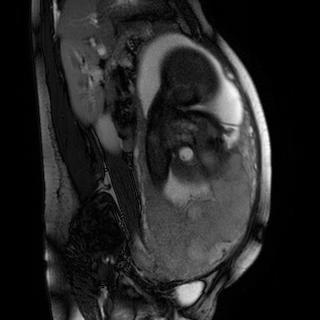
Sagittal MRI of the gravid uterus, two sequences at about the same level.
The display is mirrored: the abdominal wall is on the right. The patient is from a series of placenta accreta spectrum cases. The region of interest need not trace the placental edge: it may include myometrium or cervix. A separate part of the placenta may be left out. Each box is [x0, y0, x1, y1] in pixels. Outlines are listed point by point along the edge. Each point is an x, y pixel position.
Image 1, BTFE (balanced gradient echo): placental region of interest, outline 135,147 141,229 157,268 172,279 207,274 232,252 249,223 254,198 243,157 238,149 230,156 230,168 213,186 209,201 189,200 175,213 156,194.
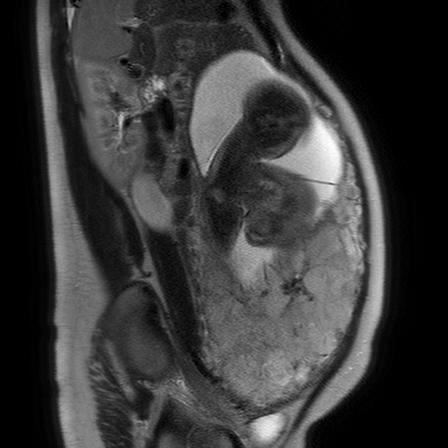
Image 2, single-shot TSE: region of interest, box [186, 214, 362, 414].